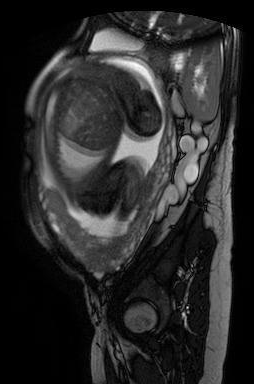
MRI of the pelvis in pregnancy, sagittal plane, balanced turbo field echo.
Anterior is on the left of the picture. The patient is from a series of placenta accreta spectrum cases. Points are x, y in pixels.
Maternal bowel: (140, 31).
Fetal limb: (118, 85).
Fetal trunk: (87, 104).
Placenta: (99, 257).
Hip bone: (173, 287).
Femoral head: (139, 318).
Gluteal muscle: (198, 318).